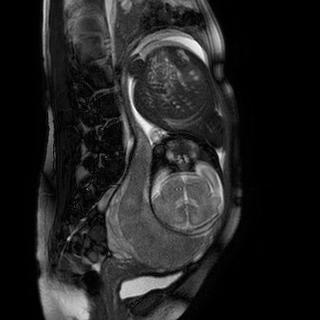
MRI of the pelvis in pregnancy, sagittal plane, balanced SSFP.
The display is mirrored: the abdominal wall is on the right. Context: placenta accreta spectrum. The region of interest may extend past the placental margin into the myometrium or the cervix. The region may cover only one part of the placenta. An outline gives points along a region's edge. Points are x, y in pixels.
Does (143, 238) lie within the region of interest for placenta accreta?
Yes, it lies within the region.
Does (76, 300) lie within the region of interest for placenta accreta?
No.
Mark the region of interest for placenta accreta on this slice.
Region of interest for placenta accreta: outline 138,126 127,173 106,217 112,254 105,257 101,268 106,282 115,285 122,279 159,275 193,262 211,237 180,236 163,230 152,218 142,196 150,149.